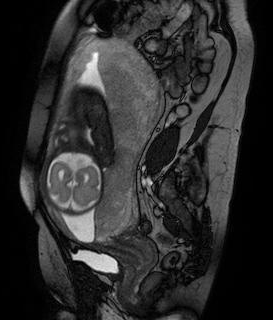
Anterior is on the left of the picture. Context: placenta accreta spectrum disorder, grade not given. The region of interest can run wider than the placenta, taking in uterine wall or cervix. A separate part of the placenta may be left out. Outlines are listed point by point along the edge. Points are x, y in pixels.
Placental MRI, sagittal, BTFE (balanced gradient echo).
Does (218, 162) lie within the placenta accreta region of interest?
No.
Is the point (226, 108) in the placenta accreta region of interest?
No, it lies outside the region.
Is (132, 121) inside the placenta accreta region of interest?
Yes, it is inside.
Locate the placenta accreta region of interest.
Placenta accreta region of interest: outline 118,37 149,62 165,101 136,168 136,230 154,244 157,260 151,270 141,272 130,262 92,246 94,211 102,200 105,171 116,157 99,51.